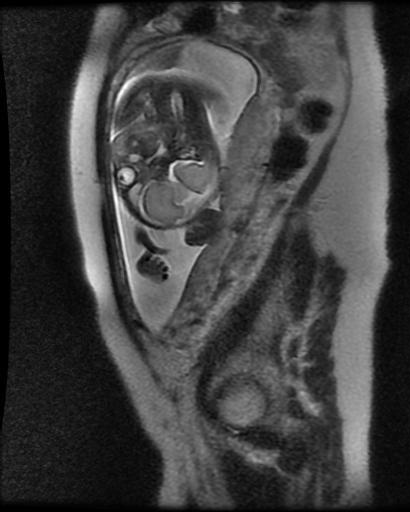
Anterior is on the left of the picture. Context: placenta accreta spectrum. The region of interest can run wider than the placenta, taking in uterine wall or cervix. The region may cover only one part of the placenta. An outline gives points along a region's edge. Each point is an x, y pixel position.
MRI of the pelvis in pregnancy, sagittal plane, single-shot turbo spin echo, slices from one side toward the other.
Image 1: placenta accreta region of interest, outline 265,93 277,96 278,128 224,289 191,342 165,338 191,273 222,230 222,184 233,135 244,110.
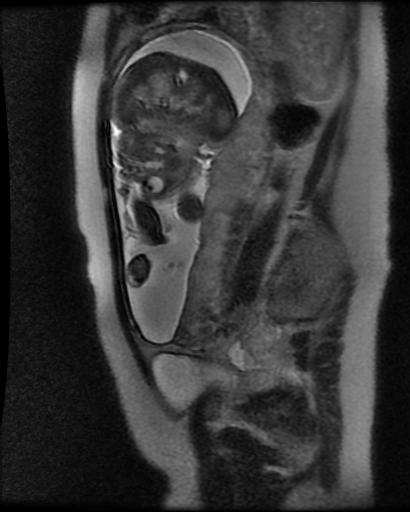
Image 2: region of interest, outline 261,85 267,163 237,251 229,326 201,349 183,345 173,340 203,235 214,160 235,138.
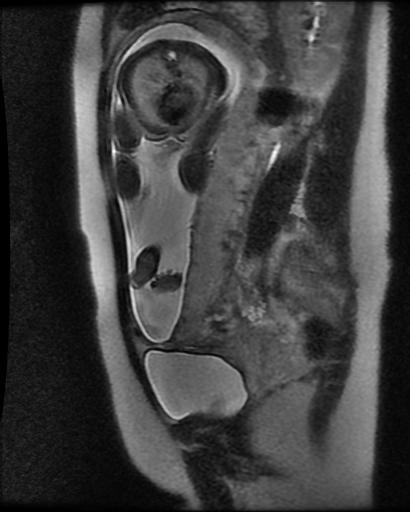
Image 3: region of interest, outline 246,83 268,128 269,151 241,238 235,325 217,344 185,346 171,340 184,308 196,215.
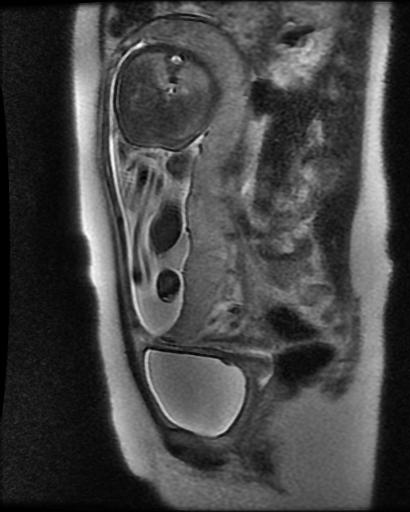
Image 4: region of interest, outline 171,15 192,15 223,28 252,71 242,171 232,212 255,310 276,339 271,371 264,374 227,353 161,343 176,325 185,303 186,267 193,249 187,204 199,152 222,99 219,75 205,54 148,34 148,22.
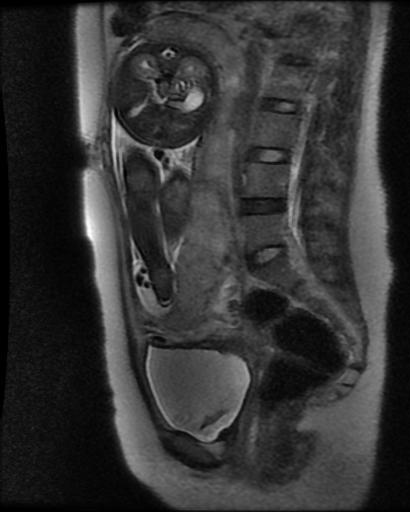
Image 5: region of interest, outline 177,13 211,19 231,34 246,66 246,81 233,119 230,166 243,319 231,334 171,340 162,334 177,304 178,254 192,208 197,147 221,113 227,81 210,49 186,38 145,37 149,22 159,15.
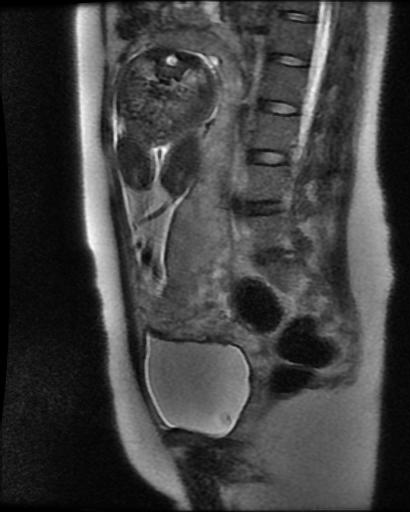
Image 6: region of interest, outline 173,25 209,30 229,48 243,77 228,181 230,318 228,331 217,339 155,330 167,292 173,219 202,173 202,151 222,106 220,76 209,57 192,47 154,42 157,31.
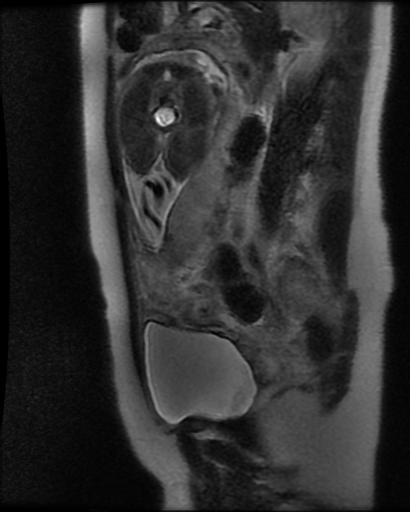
Image 7: region of interest, outline 231,76 238,106 226,166 220,239 214,255 196,276 172,269 161,248 168,214 205,162 216,136.
The region is largest on image 4.